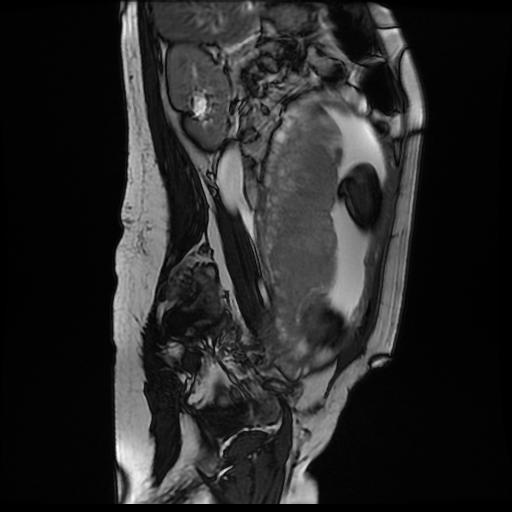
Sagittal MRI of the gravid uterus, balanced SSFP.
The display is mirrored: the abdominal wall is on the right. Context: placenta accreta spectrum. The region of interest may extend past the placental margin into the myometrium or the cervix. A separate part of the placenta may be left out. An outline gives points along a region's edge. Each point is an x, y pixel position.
Region of interest for placenta accreta: outline 315,99 293,102 276,124 258,191 275,342 286,371 300,377 329,351 305,344 300,314 332,276 341,135.
The region takes up about 6% of the picture's area.